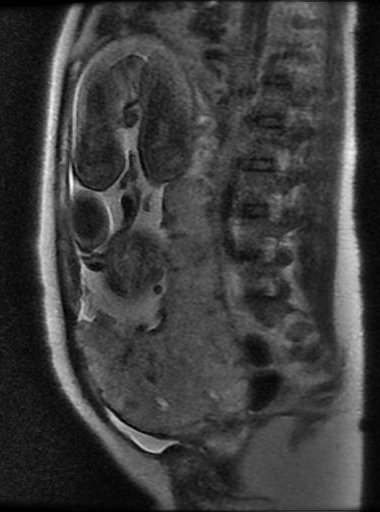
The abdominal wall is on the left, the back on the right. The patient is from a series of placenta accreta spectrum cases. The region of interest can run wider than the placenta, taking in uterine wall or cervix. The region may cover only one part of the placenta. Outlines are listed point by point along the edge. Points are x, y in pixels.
Sagittal MRI of the gravid uterus, two sequences at about the same level.
Image 1, single-shot fast spin echo: region of interest for placenta accreta, outline 192,178 211,183 221,290 245,371 244,403 235,428 167,436 124,422 102,400 76,332 79,320 141,333 161,327 173,262 165,197 172,180.
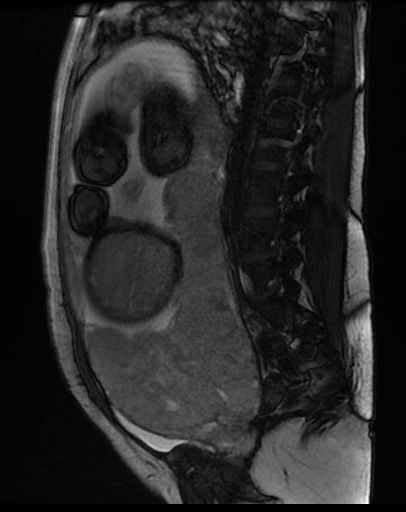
Image 2, balanced SSFP: region of interest, outline 204,76 225,121 219,224 260,392 256,442 230,454 126,420 105,397 87,349 88,329 109,327 134,339 161,332 174,315 188,268 168,185 192,165.